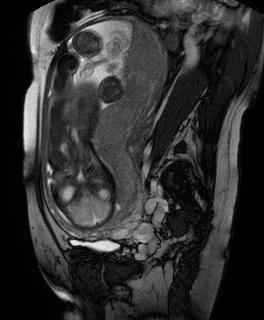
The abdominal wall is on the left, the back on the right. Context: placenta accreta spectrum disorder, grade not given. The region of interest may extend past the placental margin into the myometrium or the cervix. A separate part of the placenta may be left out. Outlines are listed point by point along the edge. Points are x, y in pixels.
Sagittal MRI of the gravid uterus, balanced SSFP.
The placental region of interest fills about 8% of the picture.
Position of the placental region of interest: outline 136,17 155,29 165,45 165,77 142,147 141,212 132,221 114,226 121,218 120,189 113,168 96,145 96,129 102,112 123,94.